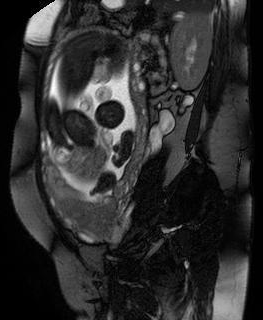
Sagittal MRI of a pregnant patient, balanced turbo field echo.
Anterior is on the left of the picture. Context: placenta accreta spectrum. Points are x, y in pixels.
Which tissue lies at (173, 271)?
Gluteal muscle.
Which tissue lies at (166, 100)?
Maternal bowel.
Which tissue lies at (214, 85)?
Paraspinal muscle.
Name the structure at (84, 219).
Placenta.